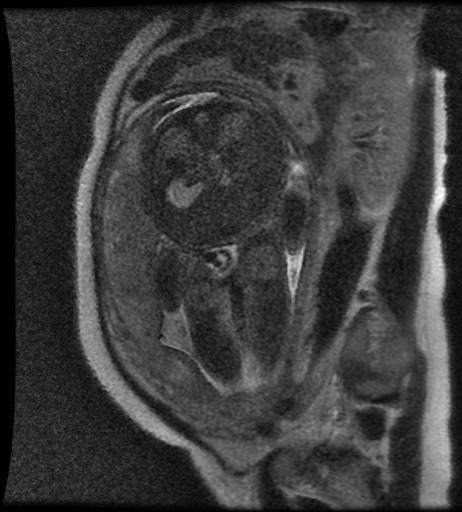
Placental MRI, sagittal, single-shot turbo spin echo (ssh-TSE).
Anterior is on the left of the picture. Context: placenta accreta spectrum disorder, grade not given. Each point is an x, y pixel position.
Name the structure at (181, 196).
Fetal trunk.
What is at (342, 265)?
Iliopsoas muscle.
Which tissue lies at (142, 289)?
Placenta.
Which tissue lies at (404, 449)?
Gluteal muscle.